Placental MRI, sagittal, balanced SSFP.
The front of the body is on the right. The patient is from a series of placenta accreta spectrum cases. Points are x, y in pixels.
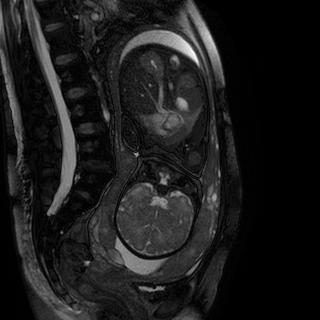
Position of the maternal vertebral body: (67, 41).
Position of the fetal trunk: (185, 84) and (145, 90).
Position of the fetal brain: (140, 197) and (152, 228).
Position of the placenta: (212, 198) and (191, 252).